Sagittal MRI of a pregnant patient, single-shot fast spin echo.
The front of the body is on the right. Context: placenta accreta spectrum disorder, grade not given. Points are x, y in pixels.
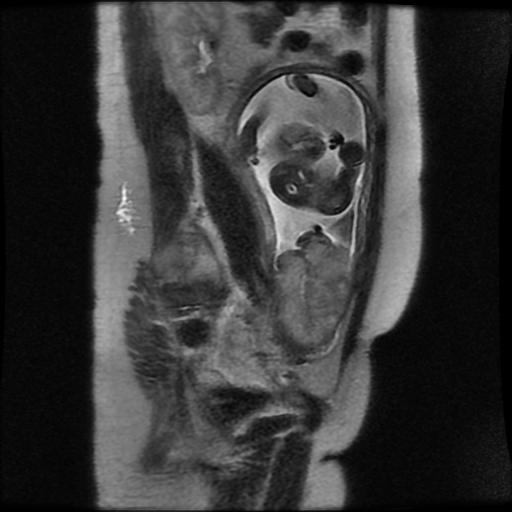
Maternal bowel: (347, 66).
Paraspinal muscle: (160, 118) and (169, 184).
Iliopsoas muscle: (230, 206).
Placenta: (310, 317).
Gluteal muscle: (167, 429).
Hip or thigh muscle: (260, 437).